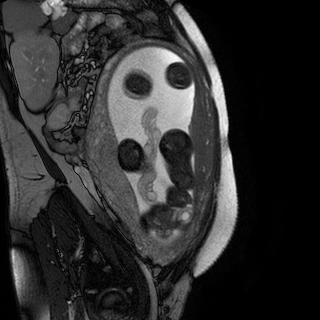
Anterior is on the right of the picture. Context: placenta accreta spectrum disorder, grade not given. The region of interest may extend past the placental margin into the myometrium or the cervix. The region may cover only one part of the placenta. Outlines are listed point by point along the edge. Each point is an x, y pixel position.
MRI of the pelvis in pregnancy, sagittal plane, balanced steady-state free precession.
Placental region of interest: outline (103, 124) (87, 126) (86, 130) (85, 151) (97, 187) (126, 228) (139, 253) (152, 264) (164, 265) (176, 257) (191, 237) (192, 223) (175, 240) (153, 242) (145, 234) (136, 214) (134, 195) (117, 161) (116, 145) (109, 125).
- The region is at most about 20% as thick as it is long.
- It takes up about 4% of the picture's area.